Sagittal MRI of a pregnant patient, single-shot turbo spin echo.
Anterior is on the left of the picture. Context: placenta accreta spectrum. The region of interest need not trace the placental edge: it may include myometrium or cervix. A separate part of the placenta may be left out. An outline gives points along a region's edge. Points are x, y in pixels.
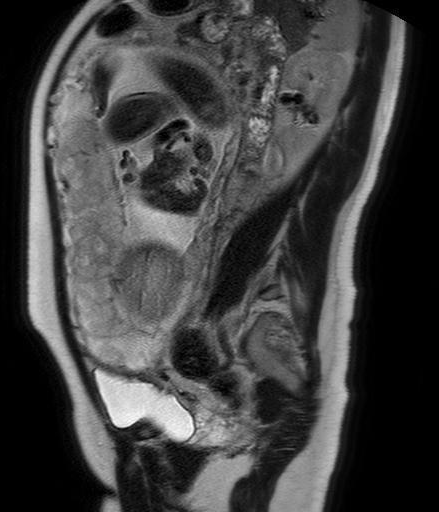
Position of the placental region of interest: outline 83,81 90,81 95,125 112,160 123,221 109,284 112,307 141,326 160,321 183,291 182,260 189,247 206,230 213,242 200,317 176,328 161,367 149,372 126,373 100,362 79,343 67,307 50,157.
- From top to bottom the region covers roughly 55% of the picture.
- It fills about 8% of the picture.